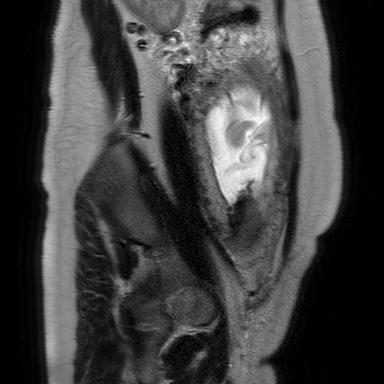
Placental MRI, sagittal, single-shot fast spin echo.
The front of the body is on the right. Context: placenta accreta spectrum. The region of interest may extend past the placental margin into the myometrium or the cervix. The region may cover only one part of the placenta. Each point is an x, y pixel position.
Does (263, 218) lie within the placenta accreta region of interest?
Yes.
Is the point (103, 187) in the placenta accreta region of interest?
No.
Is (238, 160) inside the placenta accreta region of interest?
No, it is outside.